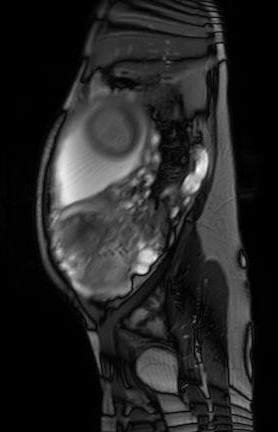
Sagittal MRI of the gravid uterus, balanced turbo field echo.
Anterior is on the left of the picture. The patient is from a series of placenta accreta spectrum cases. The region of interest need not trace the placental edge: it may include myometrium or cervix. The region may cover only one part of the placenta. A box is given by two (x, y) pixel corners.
Position of the placenta accreta region of interest: box (49, 182)-(152, 299).
- The region spans about 25% of the picture's height.